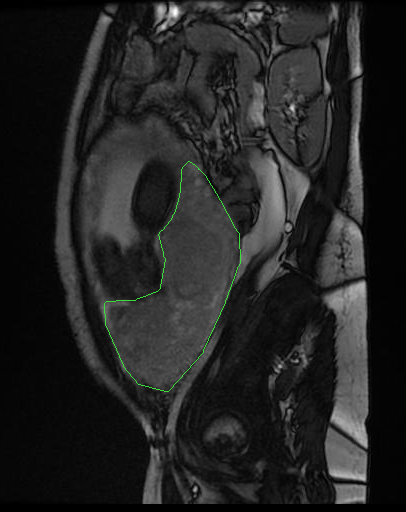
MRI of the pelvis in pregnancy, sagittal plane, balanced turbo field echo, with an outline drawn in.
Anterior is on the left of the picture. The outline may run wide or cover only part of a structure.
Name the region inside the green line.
The placenta accreta region of interest. It spans about 45% of the picture's height. At its thickest the region measures about 35% of its long extent.